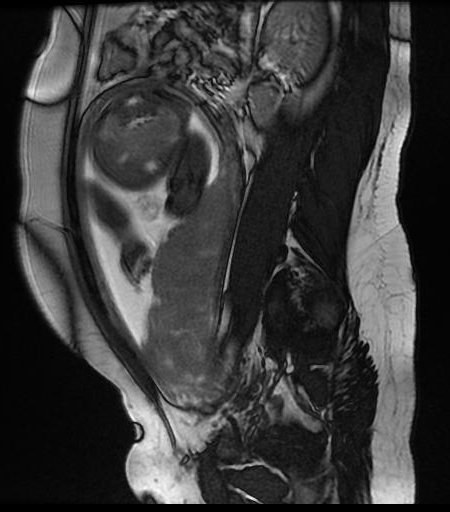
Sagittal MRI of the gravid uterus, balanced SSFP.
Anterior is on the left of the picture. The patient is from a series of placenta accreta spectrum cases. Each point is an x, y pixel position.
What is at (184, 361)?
Placenta.
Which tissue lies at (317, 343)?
Hip bone.
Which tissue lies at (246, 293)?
Iliopsoas muscle.
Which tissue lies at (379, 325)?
Subcutaneous fat.
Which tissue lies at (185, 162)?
Fetal limb.